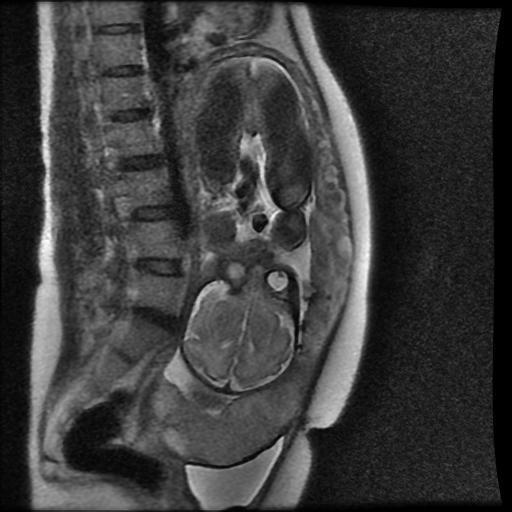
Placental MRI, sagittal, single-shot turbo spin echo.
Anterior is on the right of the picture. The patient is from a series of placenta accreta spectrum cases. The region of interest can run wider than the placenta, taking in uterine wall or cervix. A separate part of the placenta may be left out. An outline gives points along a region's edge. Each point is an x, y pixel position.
Position of the region of interest for placenta accreta: outline (326, 203) (317, 205) (310, 223) (311, 305) (297, 360) (283, 379) (244, 396) (222, 416) (216, 416) (189, 404) (152, 366) (144, 372) (124, 433) (131, 447) (178, 464) (224, 465) (251, 455) (287, 429) (316, 373) (347, 295) (352, 252) (341, 218).
Measurements: The region fills about 6% of the picture. It spans about 50% of the picture's height.